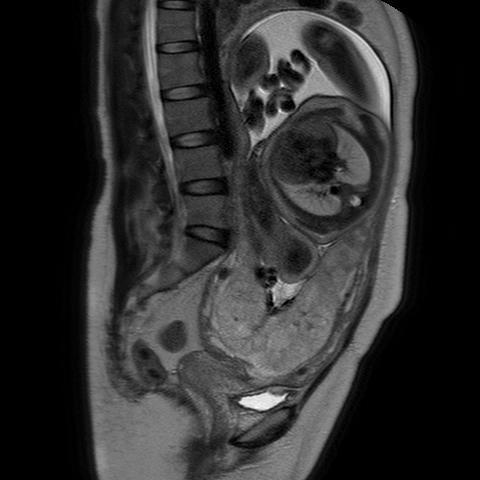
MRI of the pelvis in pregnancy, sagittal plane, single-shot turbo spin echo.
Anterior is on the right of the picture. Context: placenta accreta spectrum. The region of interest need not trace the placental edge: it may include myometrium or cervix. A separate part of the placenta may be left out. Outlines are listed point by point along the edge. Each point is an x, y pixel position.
{"placenta accreta region of interest": "outline (225, 84) (232, 131) (232, 245) (205, 285) (199, 317) (204, 341) (233, 357) (240, 372) (203, 350) (180, 363) (181, 378) (229, 394) (277, 383) (293, 388) (308, 383) (339, 343) (363, 283) (377, 210) (329, 249) (296, 299) (281, 311) (268, 309) (242, 208) (240, 165) (248, 144)"}
The region takes up about 9% of the picture's area. It spans about 65% of the picture's height.